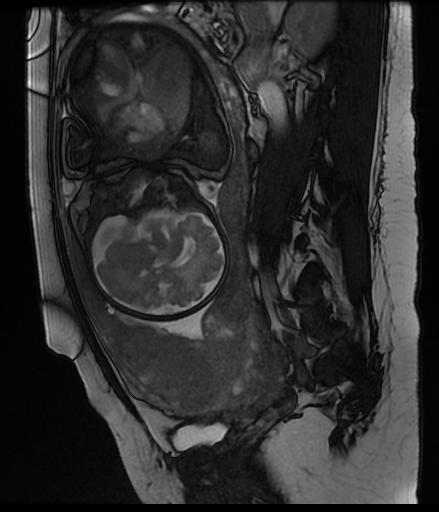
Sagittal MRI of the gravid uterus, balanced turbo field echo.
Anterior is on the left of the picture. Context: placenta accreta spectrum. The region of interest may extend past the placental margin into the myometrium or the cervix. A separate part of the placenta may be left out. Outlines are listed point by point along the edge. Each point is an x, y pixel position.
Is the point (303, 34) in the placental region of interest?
No.
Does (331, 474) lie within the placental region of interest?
No, it lies outside the region.
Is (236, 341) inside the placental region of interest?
Yes, it is inside.
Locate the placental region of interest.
Placental region of interest: outline 238,133 250,195 245,221 251,288 284,350 285,387 282,398 253,418 172,417 126,388 97,336 71,268 62,214 97,296 121,323 136,332 201,342 204,316 228,288 234,260 219,196 235,164.